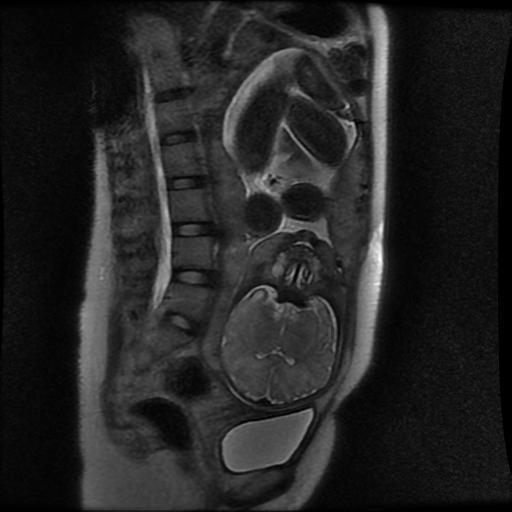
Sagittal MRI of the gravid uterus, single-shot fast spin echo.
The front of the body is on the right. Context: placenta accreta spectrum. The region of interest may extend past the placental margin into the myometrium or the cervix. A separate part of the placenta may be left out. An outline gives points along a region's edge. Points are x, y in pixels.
Position of the region of interest for placenta accreta: outline (210, 133) (209, 166) (223, 232) (223, 251) (219, 279) (204, 326) (202, 342) (202, 353) (217, 384) (212, 392) (193, 401) (194, 420) (201, 433) (239, 420) (252, 412) (226, 389) (220, 379) (216, 362) (220, 326) (246, 259) (247, 238) (241, 224) (242, 179).
The region is at most about 10% as thick as it is long.